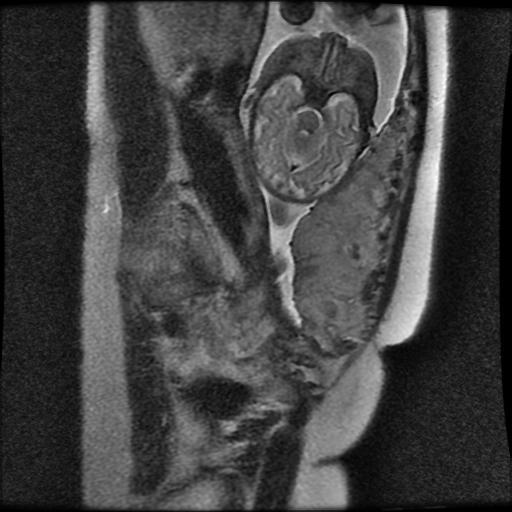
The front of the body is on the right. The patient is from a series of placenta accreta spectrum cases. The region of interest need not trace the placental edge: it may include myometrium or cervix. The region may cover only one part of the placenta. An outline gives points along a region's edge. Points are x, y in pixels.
MRI of the pelvis in pregnancy, sagittal plane, single-shot fast spin echo.
Position of the region of interest for placenta accreta: outline 402,94 346,185 307,212 293,235 297,327 279,310 267,254 278,348 289,373 319,372 351,350 376,307 412,151.
The region is at most about 30% as thick as it is long. It takes up about 7% of the picture's area.